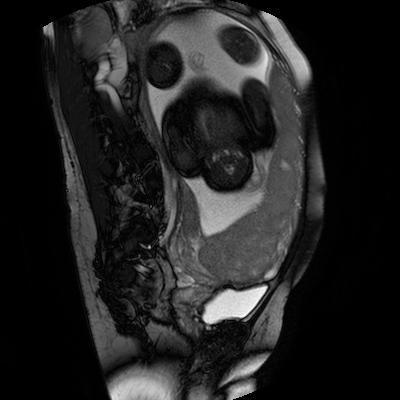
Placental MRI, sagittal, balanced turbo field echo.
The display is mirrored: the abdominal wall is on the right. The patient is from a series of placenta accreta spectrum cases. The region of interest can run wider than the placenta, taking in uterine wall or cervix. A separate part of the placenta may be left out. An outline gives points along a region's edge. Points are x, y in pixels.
- From top to bottom the placenta accreta region of interest covers roughly 60% of the picture.
- It takes up about 8% of the picture's area.
Placenta accreta region of interest: outline (279, 54) (271, 93) (283, 131) (261, 207) (221, 235) (206, 239) (194, 200) (179, 179) (177, 220) (169, 244) (182, 283) (251, 286) (276, 275) (283, 260) (301, 200) (304, 148) (300, 102).